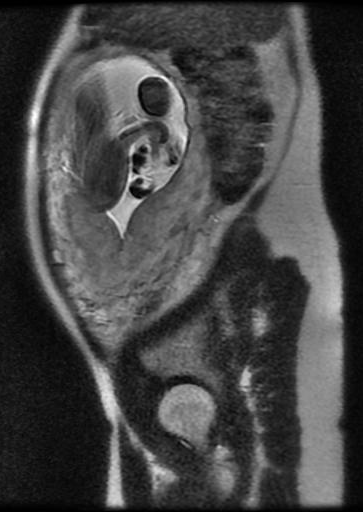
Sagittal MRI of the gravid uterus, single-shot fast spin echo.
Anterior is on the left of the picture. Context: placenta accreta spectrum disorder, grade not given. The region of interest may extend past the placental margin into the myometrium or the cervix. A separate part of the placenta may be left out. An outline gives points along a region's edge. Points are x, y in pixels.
Placental region of interest: outline (202, 118) (215, 200) (179, 274) (163, 302) (135, 323) (90, 318) (68, 291) (46, 240) (47, 164) (62, 165) (75, 179) (88, 211) (107, 214) (121, 248) (135, 211) (183, 165).
The region spans about 40% of the picture's height. It takes up about 9% of the picture's area.